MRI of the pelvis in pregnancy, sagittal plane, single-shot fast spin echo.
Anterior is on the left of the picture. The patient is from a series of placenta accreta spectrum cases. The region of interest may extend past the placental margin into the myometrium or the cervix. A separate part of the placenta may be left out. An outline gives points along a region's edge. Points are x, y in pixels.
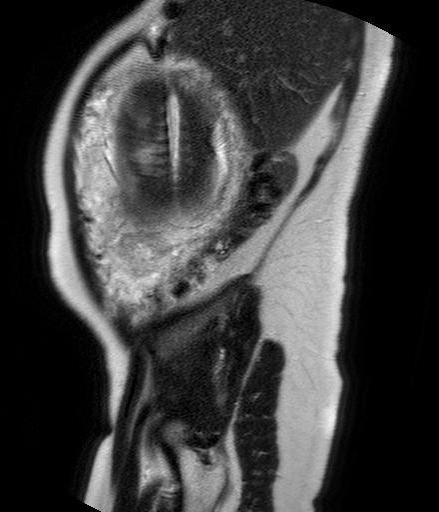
Measurements: The placenta accreta region of interest takes up about 5% of the picture's area.
Position of the placenta accreta region of interest: outline 100,83 106,86 103,156 122,218 134,233 166,237 194,232 216,217 173,281 146,301 110,296 96,269 79,210 75,145 88,100.